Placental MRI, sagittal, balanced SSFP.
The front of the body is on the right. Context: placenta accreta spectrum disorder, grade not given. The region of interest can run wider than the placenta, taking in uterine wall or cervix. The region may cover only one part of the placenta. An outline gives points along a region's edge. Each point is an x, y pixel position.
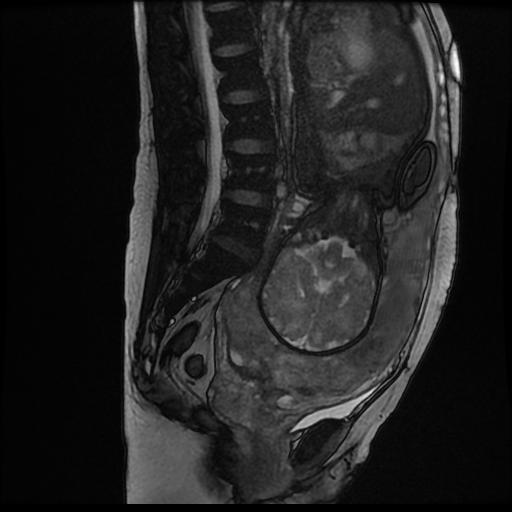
Position of the region of interest for placenta accreta: outline (444, 180) (407, 218) (396, 237) (370, 330) (332, 356) (281, 350) (273, 344) (260, 317) (259, 284) (278, 234) (280, 208) (259, 260) (226, 287) (215, 307) (213, 387) (221, 409) (258, 426) (298, 420) (355, 397) (397, 369) (425, 290).
- The region fills about 8% of the picture.
- It spans about 50% of the picture's height.